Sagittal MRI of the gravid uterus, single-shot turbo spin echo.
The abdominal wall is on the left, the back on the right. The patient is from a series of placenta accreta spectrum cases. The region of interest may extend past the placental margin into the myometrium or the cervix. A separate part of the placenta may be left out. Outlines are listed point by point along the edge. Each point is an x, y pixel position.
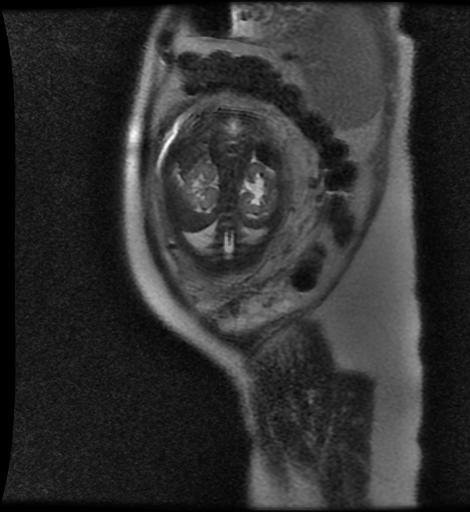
Measurements: The region of interest for placenta accreta takes up about 4% of the picture's area. It is at most about 20% as thick as it is long.
Position of the region of interest for placenta accreta: outline 268,108 283,116 317,153 320,206 311,241 274,292 275,300 237,321 219,321 192,302 162,246 170,240 185,267 210,280 237,278 263,264 294,216 292,167.